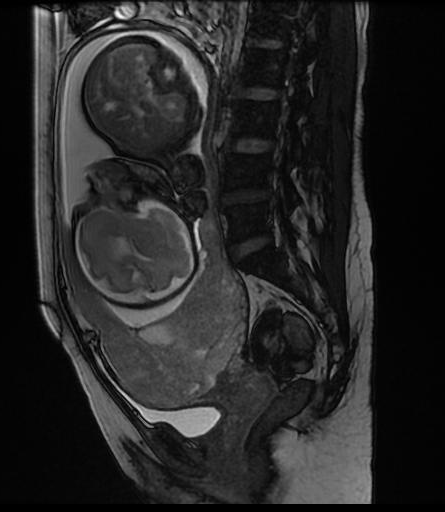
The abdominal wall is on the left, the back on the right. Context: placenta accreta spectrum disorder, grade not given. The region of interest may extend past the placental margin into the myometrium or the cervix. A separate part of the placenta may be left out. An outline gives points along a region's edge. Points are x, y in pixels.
Placental MRI, sagittal, balanced turbo field echo.
Measurements: The placenta accreta region of interest fills about 9% of the picture.
Placenta accreta region of interest: outline (216, 211) (247, 298) (250, 359) (270, 378) (272, 396) (248, 412) (228, 414) (207, 406) (140, 406) (104, 367) (97, 329) (74, 308) (61, 225) (70, 227) (94, 295) (130, 327) (147, 327) (166, 320) (194, 288) (201, 225).